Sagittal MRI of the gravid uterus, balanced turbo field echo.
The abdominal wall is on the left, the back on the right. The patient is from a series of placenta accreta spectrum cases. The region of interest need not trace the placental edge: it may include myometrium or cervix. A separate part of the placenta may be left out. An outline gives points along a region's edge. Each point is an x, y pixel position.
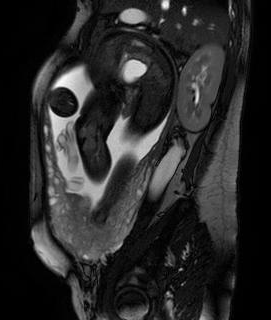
Position of the region of interest for placenta accreta: outline 128,185 145,190 121,244 100,260 84,260 69,251 52,223 56,202 65,194 82,196 89,205 87,220 100,230.
- The region spans about 25% of the picture's height.